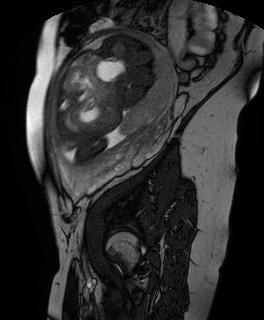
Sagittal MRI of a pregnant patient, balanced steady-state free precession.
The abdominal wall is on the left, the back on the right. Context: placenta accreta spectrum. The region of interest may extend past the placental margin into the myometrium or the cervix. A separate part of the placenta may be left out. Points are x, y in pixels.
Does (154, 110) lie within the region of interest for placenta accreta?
Yes, it lies within the region.
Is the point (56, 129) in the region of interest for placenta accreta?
No.